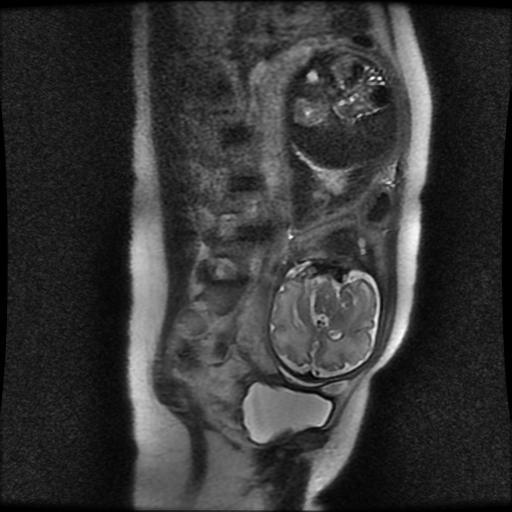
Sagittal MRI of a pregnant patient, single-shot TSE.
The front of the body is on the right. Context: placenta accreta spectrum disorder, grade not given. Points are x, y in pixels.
{"fetal trunk": "(378, 131)", "maternal vertebral body": "(202, 132)", "placenta": "(277, 218) and (263, 284)", "subcutaneous fat": "(151, 256)", "fetal brain": "(366, 301)", "gluteal muscle": "(171, 452)", "rectum or sigmoid colon": "(233, 468)"}